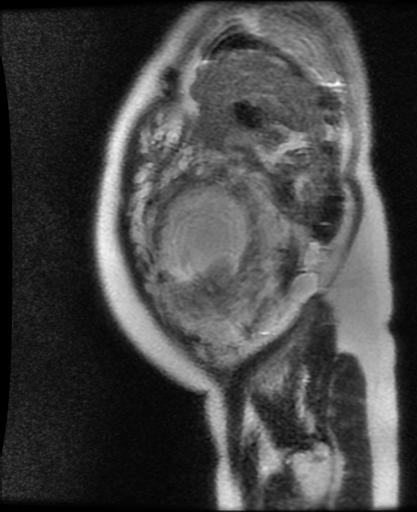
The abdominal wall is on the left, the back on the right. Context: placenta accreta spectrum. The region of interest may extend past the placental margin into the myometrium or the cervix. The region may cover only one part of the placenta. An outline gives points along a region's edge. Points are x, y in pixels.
Sagittal MRI of the gravid uterus, single-shot turbo spin echo.
The placental region of interest fills about 4% of the picture. From top to bottom the region covers roughly 30% of the picture.
Position of the placental region of interest: outline 238,183 263,192 281,214 284,253 276,295 262,319 240,341 221,342 178,325 158,284 216,294 241,275 251,254 251,225.